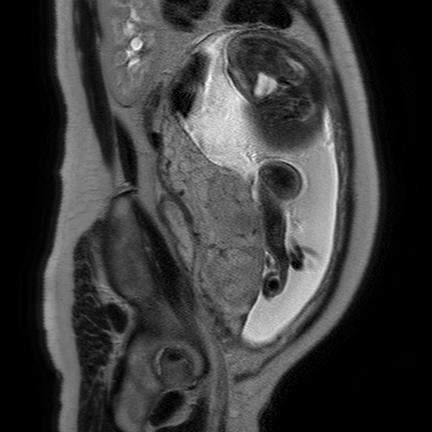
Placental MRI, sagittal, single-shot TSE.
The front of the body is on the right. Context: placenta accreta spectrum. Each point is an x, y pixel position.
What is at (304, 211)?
Amniotic fluid.
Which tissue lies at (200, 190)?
Placenta.
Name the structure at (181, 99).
Maternal bowel.
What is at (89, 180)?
Subcutaneous fat.
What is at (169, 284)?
Iliopsoas muscle.